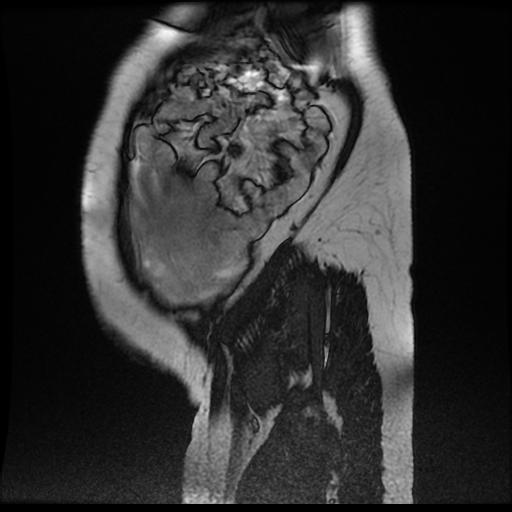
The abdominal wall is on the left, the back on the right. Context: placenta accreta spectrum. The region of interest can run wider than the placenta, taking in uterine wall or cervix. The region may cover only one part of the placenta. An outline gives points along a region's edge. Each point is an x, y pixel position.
Sagittal MRI of the gravid uterus, balanced SSFP, slices from one side toward the other.
Image 1: placental region of interest, outline (168, 172) (206, 176) (214, 200) (245, 219) (248, 269) (235, 288) (208, 301) (176, 305) (149, 286) (136, 254) (136, 213) (155, 205).
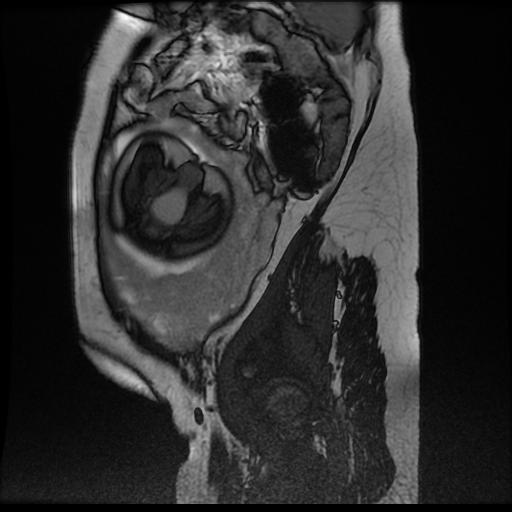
Image 2: region of interest, outline (197, 131) (238, 155) (254, 188) (284, 209) (274, 226) (270, 260) (249, 283) (235, 315) (205, 332) (195, 347) (178, 351) (159, 341) (121, 294) (98, 223) (99, 187) (103, 171) (107, 225) (140, 266) (163, 276) (202, 270) (220, 248) (236, 203) (218, 159) (195, 141).
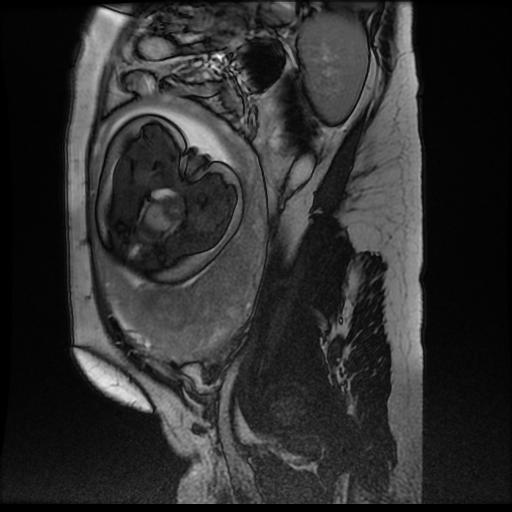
Image 3: region of interest, outline (217, 119) (253, 150) (263, 173) (267, 195) (264, 266) (250, 323) (228, 357) (207, 362) (167, 361) (148, 354) (126, 336) (106, 300) (94, 239) (109, 251) (128, 283) (139, 289) (187, 289) (199, 278) (241, 231) (246, 204) (234, 155) (213, 120).
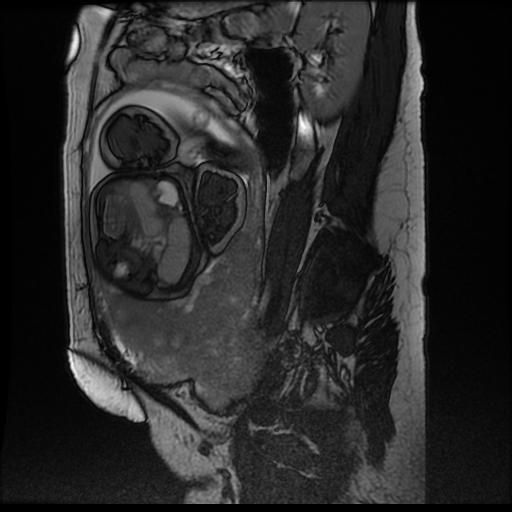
Image 4: region of interest, outline (260, 168) (265, 206) (255, 328) (267, 359) (253, 391) (217, 408) (193, 393) (189, 378) (161, 383) (121, 354) (104, 319) (103, 289) (164, 303) (189, 294) (243, 230).
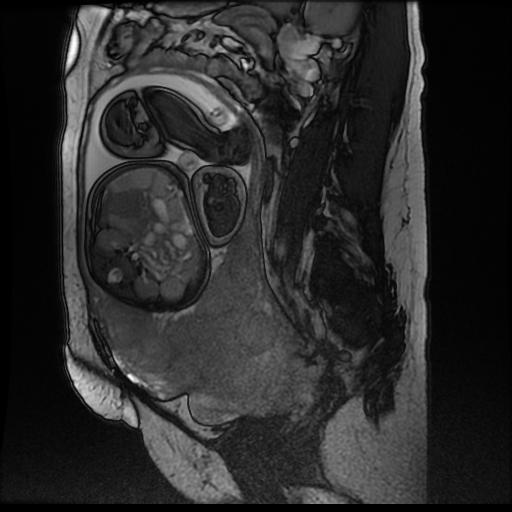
Image 5: region of interest, outline (260, 204) (268, 288) (320, 357) (322, 372) (295, 415) (241, 413) (203, 425) (193, 419) (187, 394) (162, 399) (124, 372) (92, 305) (109, 299) (156, 320) (191, 308).
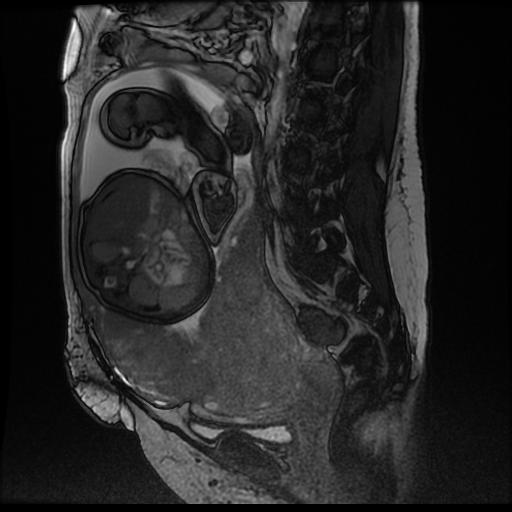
Image 6: region of interest, outline (258, 203) (267, 270) (277, 291) (306, 341) (326, 345) (342, 370) (341, 396) (313, 426) (209, 426) (194, 421) (186, 402) (159, 407) (119, 376) (82, 294) (105, 313) (196, 334) (217, 285) (222, 252).
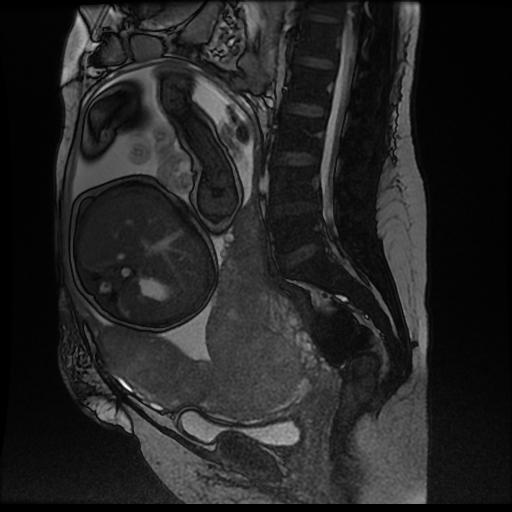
Image 7: region of interest, outline (254, 198) (279, 285) (341, 379) (339, 411) (327, 424) (301, 427) (292, 420) (246, 427) (187, 407) (161, 414) (96, 357) (99, 334) (119, 326) (160, 335) (188, 358) (213, 362) (207, 340) (213, 298) (232, 224).
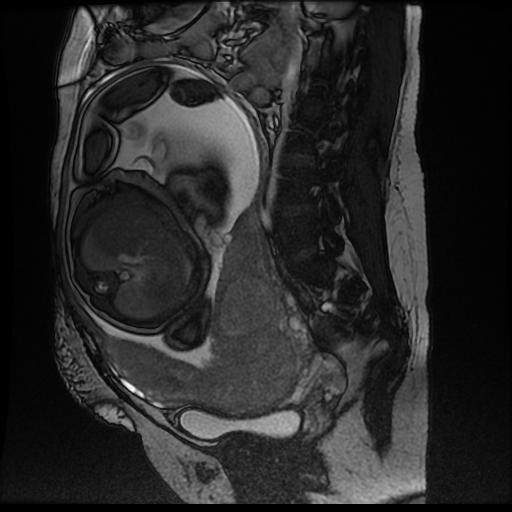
Image 8: region of interest, outline (255, 203) (271, 256) (320, 352) (337, 355) (343, 365) (339, 400) (314, 416) (282, 409) (235, 419) (207, 407) (158, 408) (114, 378) (98, 341) (116, 338) (206, 368) (229, 235).
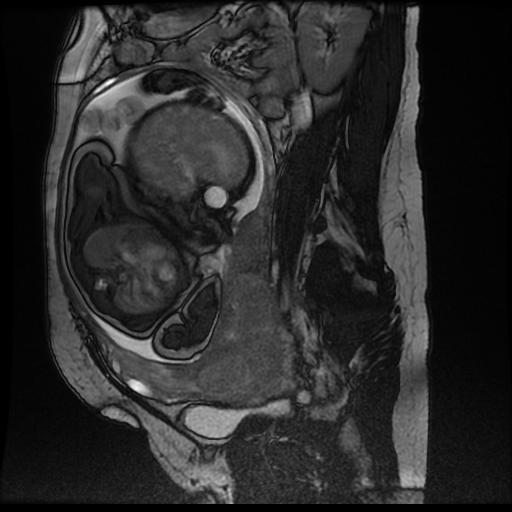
Image 9: region of interest, outline (270, 204) (268, 283) (292, 326) (296, 377) (291, 391) (262, 406) (225, 408) (211, 401) (157, 401) (131, 390) (101, 350) (117, 349) (165, 364) (198, 364) (220, 319) (238, 230) (251, 213).
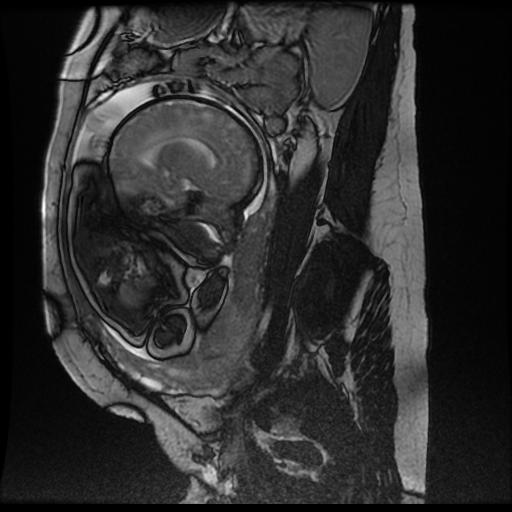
Image 10: region of interest, outline (270, 211) (263, 252) (263, 290) (248, 361) (251, 370) (246, 381) (236, 390) (217, 397) (208, 392) (201, 397) (192, 393) (160, 394) (141, 385) (107, 350) (107, 334) (133, 359) (161, 365) (191, 355) (201, 335) (208, 331) (225, 306) (237, 244) (247, 224).
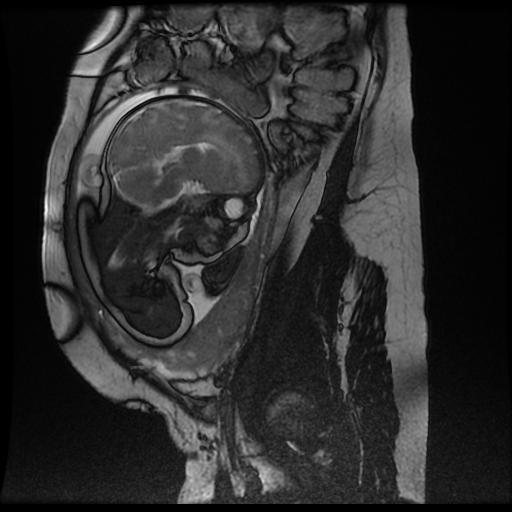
Image 11: region of interest, outline (274, 175) (276, 201) (270, 240) (247, 328) (233, 361) (196, 379) (171, 380) (156, 375) (113, 339) (105, 319) (113, 332) (153, 348) (177, 341) (233, 277).
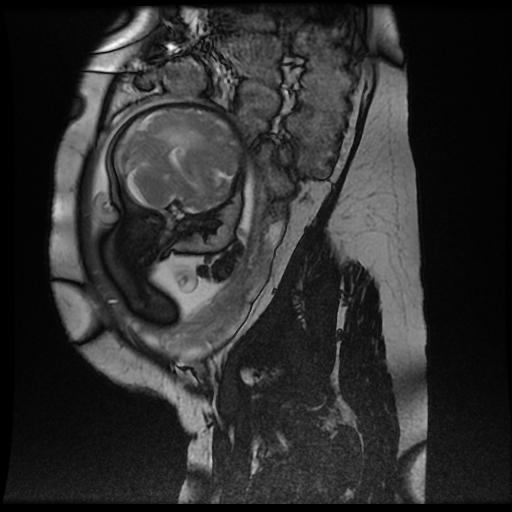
Image 12: region of interest, outline (263, 178) (283, 219) (271, 265) (245, 320) (195, 361) (163, 353) (134, 332) (125, 316) (142, 325) (167, 329) (194, 315) (228, 281) (243, 256) (254, 223) (255, 194).